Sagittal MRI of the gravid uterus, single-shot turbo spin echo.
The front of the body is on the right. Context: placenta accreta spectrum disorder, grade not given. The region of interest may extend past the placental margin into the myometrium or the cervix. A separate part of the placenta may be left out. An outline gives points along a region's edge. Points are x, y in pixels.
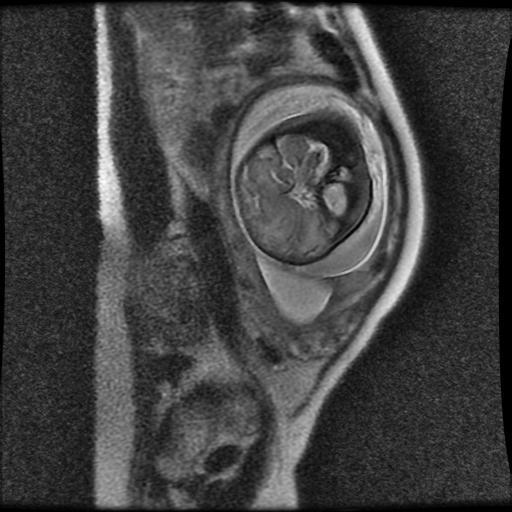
Region of interest for placenta accreta: outline 254,254 243,254 234,261 245,327 250,336 270,343 278,353 306,361 334,354 347,341 377,296 383,275 357,270 345,277 323,278 336,286 335,291 323,311 310,324 301,326 283,320 275,309.
The region spans about 20% of the picture's height. It takes up about 3% of the picture's area.